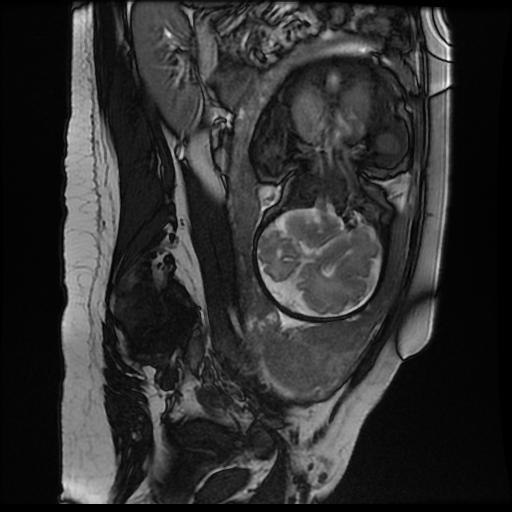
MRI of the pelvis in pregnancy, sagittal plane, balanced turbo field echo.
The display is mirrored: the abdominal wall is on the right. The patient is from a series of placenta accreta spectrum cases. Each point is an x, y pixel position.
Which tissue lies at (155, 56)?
Maternal kidney.
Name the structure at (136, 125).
Paraspinal muscle.
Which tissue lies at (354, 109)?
Fetal trunk.
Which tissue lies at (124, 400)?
Gluteal muscle.
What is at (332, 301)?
Fetal brain.